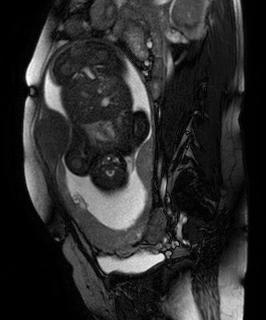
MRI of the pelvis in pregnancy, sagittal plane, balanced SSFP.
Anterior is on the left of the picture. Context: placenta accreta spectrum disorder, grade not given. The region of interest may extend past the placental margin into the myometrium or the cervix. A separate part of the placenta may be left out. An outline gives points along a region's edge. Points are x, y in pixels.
{"placental region of interest": "outline 154,136 153,175 147,227 140,239 134,244 137,246 136,250 128,256 119,257 114,253 102,254 75,223 54,186 50,170 51,162 60,153 61,162 66,169 66,187 69,196 79,210 85,212 99,224 107,228 118,231 129,230 136,223 144,210 145,201 149,191 138,174 136,160 141,148"}
The region fills about 4% of the picture. From top to bottom the region covers roughly 40% of the picture.